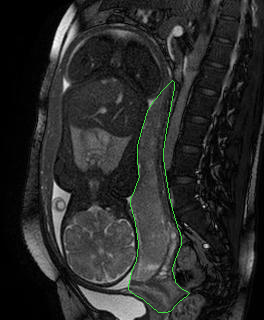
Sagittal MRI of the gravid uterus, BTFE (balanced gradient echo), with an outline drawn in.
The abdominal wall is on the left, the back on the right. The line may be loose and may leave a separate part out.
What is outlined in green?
The placental region of interest. At its thickest the region measures about 20% of its long extent. It spans about 70% of the picture's height.